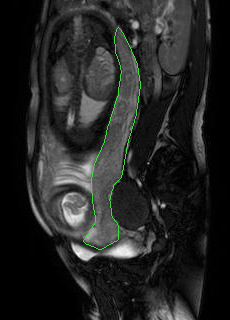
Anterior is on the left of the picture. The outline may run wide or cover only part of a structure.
Sagittal MRI of a pregnant patient, balanced turbo field echo, with an outline drawn in.
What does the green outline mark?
The placental region of interest. It spans about 70% of the picture's height.